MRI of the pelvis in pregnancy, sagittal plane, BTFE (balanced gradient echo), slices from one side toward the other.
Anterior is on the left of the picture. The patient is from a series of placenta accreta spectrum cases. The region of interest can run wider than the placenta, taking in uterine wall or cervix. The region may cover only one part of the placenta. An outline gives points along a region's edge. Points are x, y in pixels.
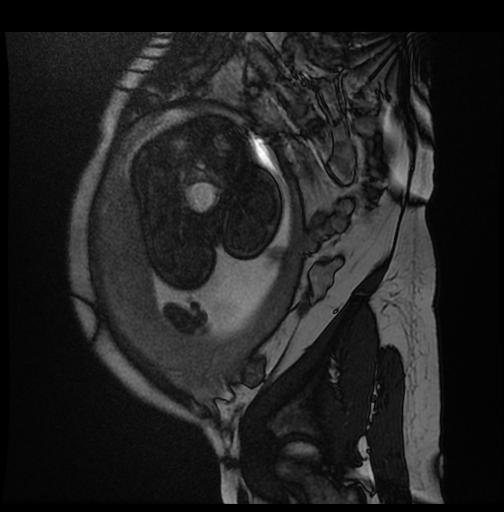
Image 1: placental region of interest, outline (119, 166) (163, 324) (206, 337) (260, 339) (237, 362) (228, 388) (203, 394) (179, 384) (125, 336) (104, 289) (93, 236).
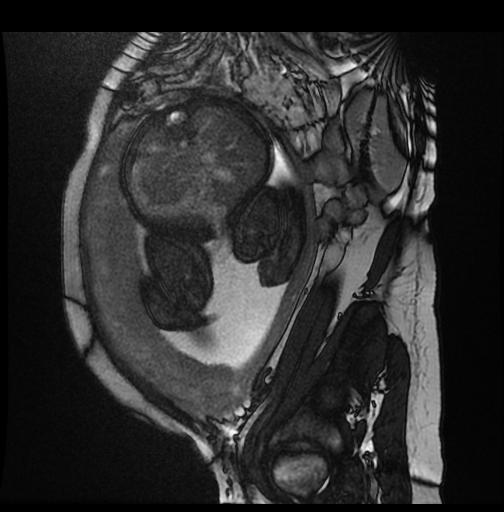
Image 2: region of interest, outline (132, 117) (115, 180) (130, 221) (141, 300) (151, 329) (170, 347) (236, 372) (255, 367) (245, 393) (224, 417) (194, 414) (167, 398) (110, 338) (92, 294) (86, 255) (90, 192) (112, 132).
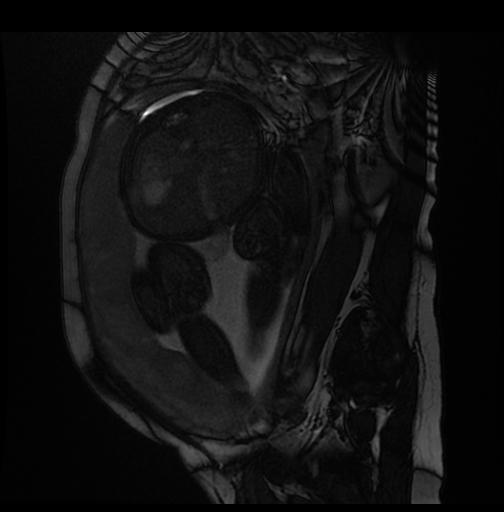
Image 3: region of interest, outline (123, 117) (136, 118) (120, 147) (116, 191) (129, 229) (126, 298) (164, 350) (183, 356) (233, 402) (270, 426) (258, 438) (231, 445) (213, 443) (172, 423) (143, 402) (115, 369) (97, 337) (88, 292) (81, 201) (100, 138) (110, 120).
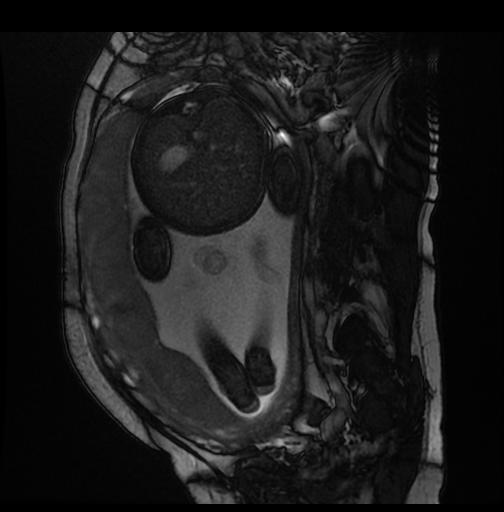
Image 4: region of interest, outline (121, 112) (140, 112) (126, 156) (130, 261) (153, 310) (157, 340) (199, 368) (234, 412) (287, 426) (228, 455) (200, 446) (160, 419) (92, 329) (81, 289) (76, 196) (99, 119).
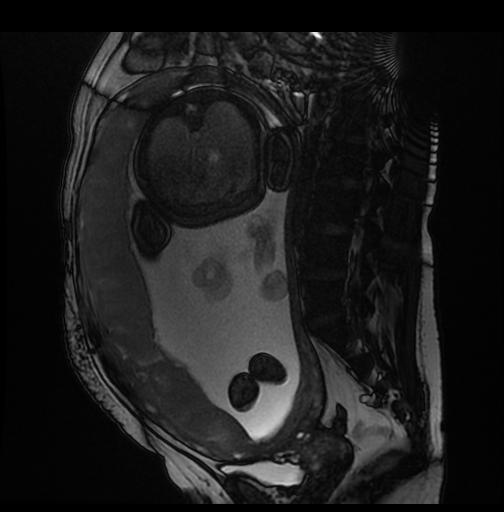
Image 5: region of interest, outline (112, 111) (136, 116) (124, 165) (122, 215) (156, 341) (214, 410) (228, 414) (260, 443) (278, 448) (244, 464) (216, 460) (186, 446) (145, 411) (86, 293) (75, 237) (77, 200) (98, 118).
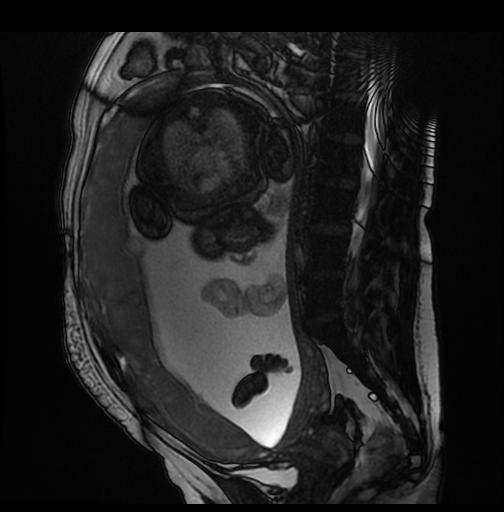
Image 6: region of interest, outline (125, 117) (142, 126) (121, 189) (122, 222) (157, 356) (190, 394) (248, 438) (292, 442) (312, 427) (329, 428) (351, 452) (339, 469) (320, 469) (308, 459) (220, 468) (139, 404) (131, 366) (77, 266) (76, 228) (94, 149) (108, 124).
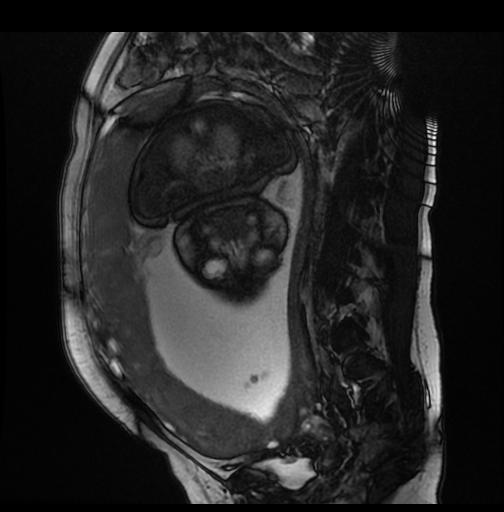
Image 7: region of interest, outline (107, 118) (131, 131) (149, 130) (130, 175) (127, 239) (146, 326) (164, 365) (184, 385) (265, 423) (254, 443) (234, 454) (208, 457) (184, 443) (98, 357) (80, 258) (81, 206) (89, 158).
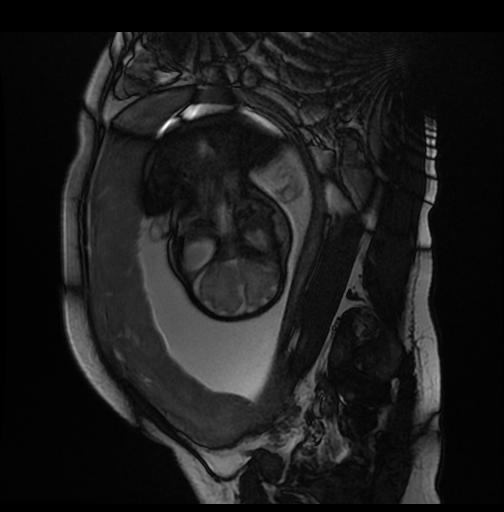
Image 8: region of interest, outline (106, 130) (146, 145) (136, 231) (143, 285) (168, 357) (201, 387) (255, 405) (250, 431) (230, 447) (192, 442) (102, 355) (91, 319) (86, 250) (88, 203).
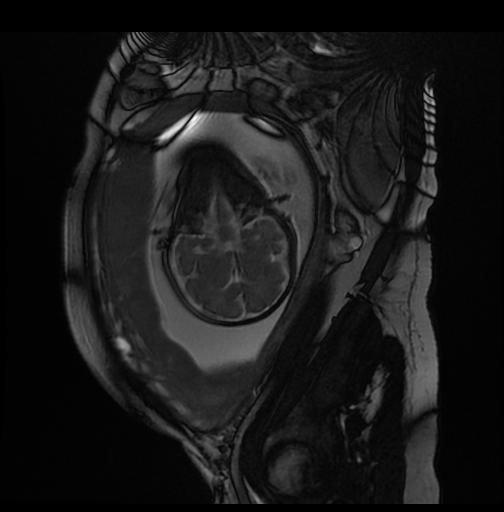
Image 9: region of interest, outline (148, 150) (145, 278) (158, 330) (195, 371) (244, 364) (263, 369) (235, 417) (214, 433) (193, 429) (147, 390) (128, 368) (102, 307) (92, 246) (94, 189) (105, 163).
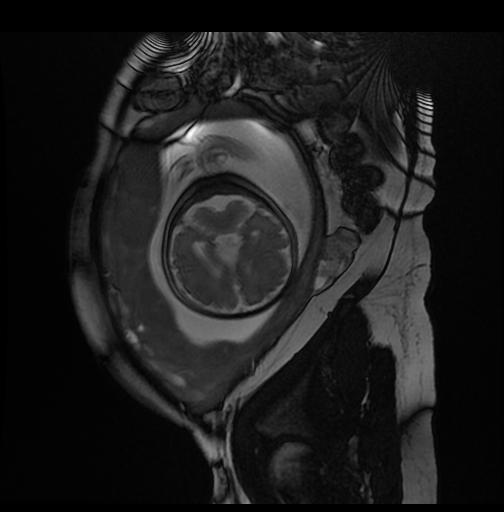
Image 10: region of interest, outline (126, 148) (159, 148) (161, 208) (149, 264) (175, 321) (205, 343) (240, 339) (206, 409) (178, 403) (134, 356) (105, 292) (93, 229) (108, 173).
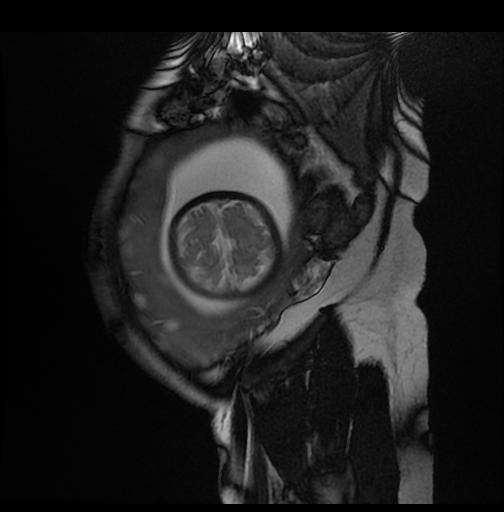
Image 11: region of interest, outline (208, 130) (220, 131) (164, 178) (159, 264) (199, 315) (228, 316) (248, 301) (270, 299) (257, 338) (199, 369) (180, 365) (156, 344) (137, 306) (121, 232) (127, 195) (147, 159) (169, 137).